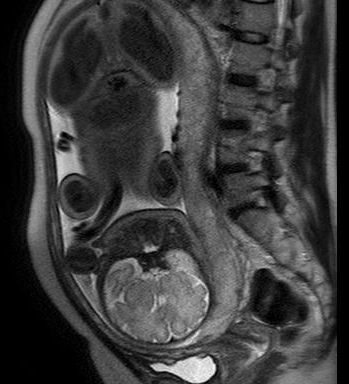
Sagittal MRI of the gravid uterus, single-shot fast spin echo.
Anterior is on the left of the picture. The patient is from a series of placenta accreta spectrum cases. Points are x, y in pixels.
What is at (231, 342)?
Cervix.
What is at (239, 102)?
Maternal vertebral body.
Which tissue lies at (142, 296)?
Fetal brain.
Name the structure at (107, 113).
Fetal trunk.
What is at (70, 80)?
Fetal limb.